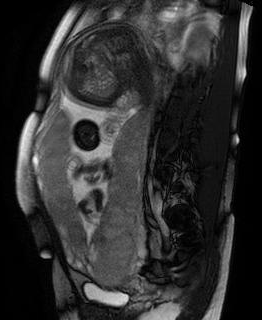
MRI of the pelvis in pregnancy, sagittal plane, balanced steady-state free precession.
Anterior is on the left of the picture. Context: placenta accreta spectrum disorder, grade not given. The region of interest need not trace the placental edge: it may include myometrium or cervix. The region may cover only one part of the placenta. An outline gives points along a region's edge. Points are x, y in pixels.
{"region of interest for placenta accreta": "outline 148,108 151,117 143,180 144,260 138,272 119,288 107,289 73,269 68,261 35,181 33,143 48,117 63,110 65,181 89,249 109,204 113,145 135,114"}
From top to bottom the region covers roughly 55% of the picture.